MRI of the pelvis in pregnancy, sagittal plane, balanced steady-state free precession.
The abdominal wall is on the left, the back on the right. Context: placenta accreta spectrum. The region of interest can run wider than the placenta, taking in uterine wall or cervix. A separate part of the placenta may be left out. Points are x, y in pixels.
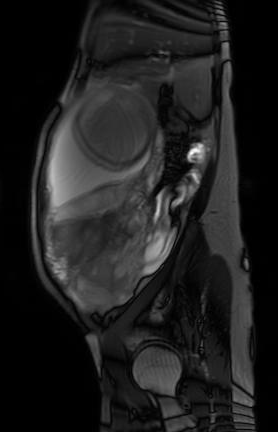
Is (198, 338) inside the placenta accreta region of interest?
No.
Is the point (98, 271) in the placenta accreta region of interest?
Yes.
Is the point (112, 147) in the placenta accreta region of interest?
No, it is outside.